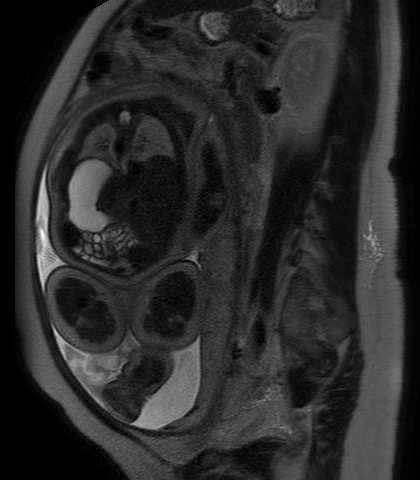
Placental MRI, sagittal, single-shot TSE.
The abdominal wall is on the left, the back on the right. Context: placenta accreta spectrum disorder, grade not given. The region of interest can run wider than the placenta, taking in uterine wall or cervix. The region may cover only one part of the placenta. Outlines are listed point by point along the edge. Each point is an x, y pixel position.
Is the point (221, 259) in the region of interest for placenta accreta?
Yes, it is inside.
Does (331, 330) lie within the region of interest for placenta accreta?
No, it lies outside the region.
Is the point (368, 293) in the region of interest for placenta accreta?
No, it is outside.
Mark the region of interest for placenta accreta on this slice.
Region of interest for placenta accreta: outline (233, 220) (237, 221) (234, 325) (229, 371) (214, 414) (194, 432) (159, 431) (196, 405) (201, 385) (201, 336) (212, 294) (204, 254).